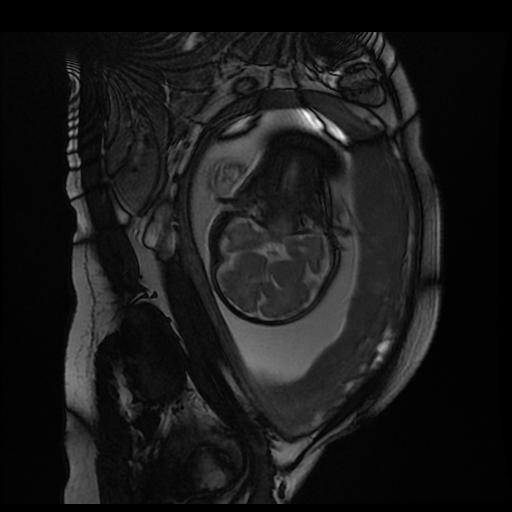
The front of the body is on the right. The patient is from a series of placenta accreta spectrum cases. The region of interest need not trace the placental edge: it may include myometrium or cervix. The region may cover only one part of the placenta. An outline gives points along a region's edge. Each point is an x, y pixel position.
Sagittal MRI of the gravid uterus, BTFE (balanced gradient echo).
The placental region of interest is at most about 20% as thick as it is long.
Placental region of interest: outline (371, 150) (354, 150) (360, 271) (341, 334) (305, 379) (260, 383) (264, 416) (286, 439) (300, 440) (321, 424) (377, 363) (404, 302) (413, 249) (408, 180) (397, 158).